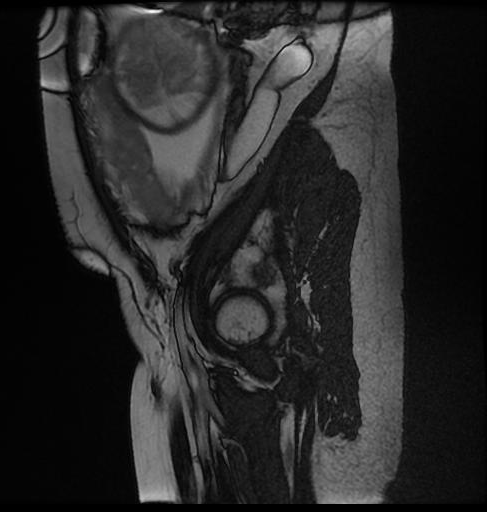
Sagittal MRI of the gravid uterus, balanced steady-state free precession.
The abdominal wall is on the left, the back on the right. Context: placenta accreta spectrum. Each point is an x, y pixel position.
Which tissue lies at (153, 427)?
Subcutaneous fat.
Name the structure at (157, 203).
Placenta.
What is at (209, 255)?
Iliopsoas muscle.